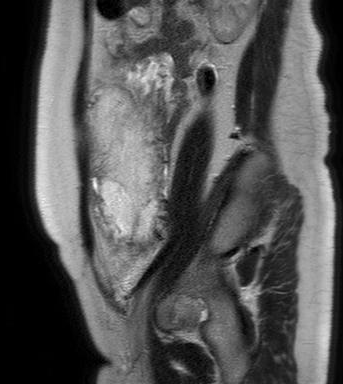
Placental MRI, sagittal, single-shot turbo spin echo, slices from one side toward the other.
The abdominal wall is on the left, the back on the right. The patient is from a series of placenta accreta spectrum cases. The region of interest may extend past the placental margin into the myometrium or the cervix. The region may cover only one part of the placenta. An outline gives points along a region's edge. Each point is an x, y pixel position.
Image 1: placental region of interest, outline 105,89 122,89 143,98 158,112 165,131 158,224 139,246 122,245 103,233 96,209 91,101.
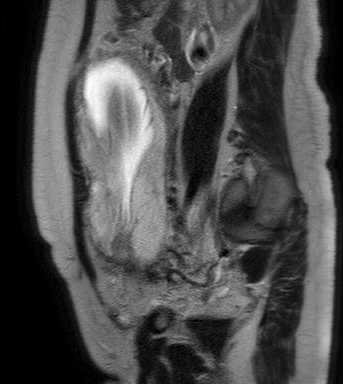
Image 2: region of interest, outline 153,87 171,111 176,129 174,186 178,242 173,261 160,276 122,267 93,246 85,219 88,190 78,148 83,101 98,139 105,144 116,163 118,198 128,220 133,206 134,178 157,129.
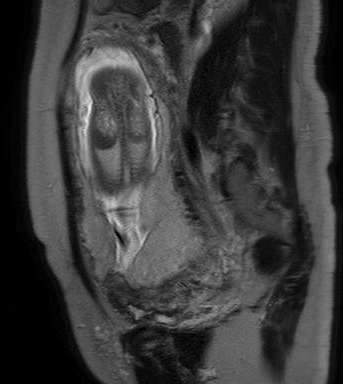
Image 3: region of interest, outline 158,94 172,108 193,195 228,275 214,306 186,315 148,311 131,303 115,309 81,251 76,224 71,157 110,232 113,270 124,273 140,253 145,242 141,191 161,158 164,141.
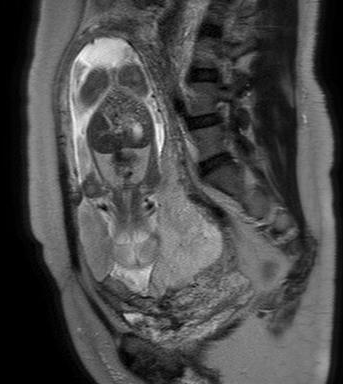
Image 4: region of interest, outline 170,116 188,176 199,199 233,239 237,268 245,278 245,287 232,302 213,318 193,322 177,323 174,317 110,305 90,278 75,226 82,201 97,209 107,220 111,238 112,265 107,274 133,293 148,294 161,243 155,190 163,170 164,124.
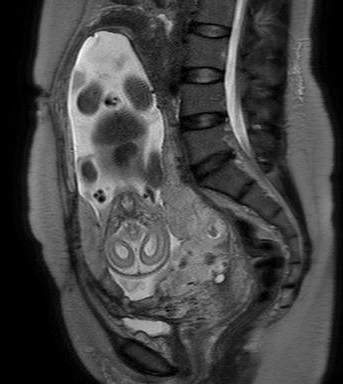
Image 5: region of interest, outline 168,128 200,189 234,225 249,270 250,286 242,308 209,328 113,315 86,282 71,229 77,194 95,217 99,253 109,278 128,301 153,296 155,277 185,239 171,231 165,213 163,145.
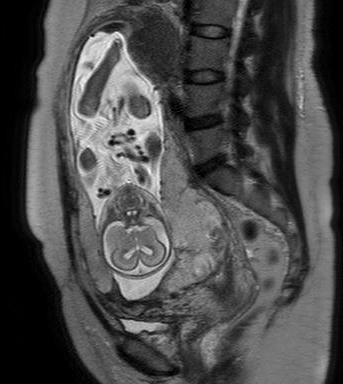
Image 6: region of interest, outline 173,125 182,134 196,177 232,223 253,273 247,302 222,321 176,316 134,319 115,313 90,286 81,265 74,175 92,210 98,253 122,296 129,300 147,296 175,262 160,192 164,141.
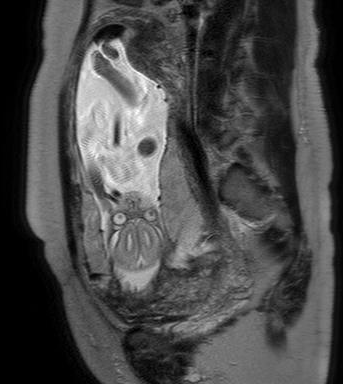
Image 7: region of interest, outline 176,121 213,227 227,231 239,247 245,263 244,290 223,308 199,316 121,314 91,276 82,233 81,192 84,187 97,205 107,266 118,290 136,292 148,286 170,247 161,208 160,169 168,147 166,134.
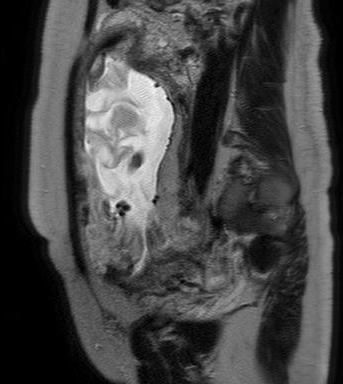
Image 8: region of interest, outline 182,111 189,115 186,165 192,186 212,210 209,251 206,264 185,292 150,297 111,283 89,264 78,146 98,172 111,214 127,216 140,230 143,251 132,263 137,274 148,261 147,217 158,197 160,168.
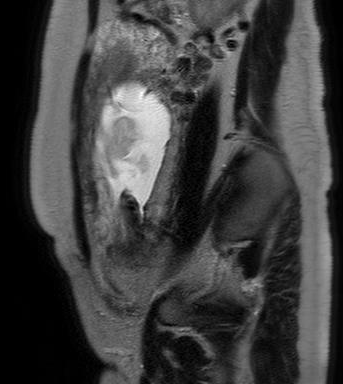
Image 9: region of interest, outline 188,115 179,149 175,236 170,254 166,261 154,269 131,271 115,262 95,245 85,217 77,162 77,143 92,122 91,144 98,169 107,181 113,204 124,190 134,194 139,218 144,222 159,169 173,140 177,124.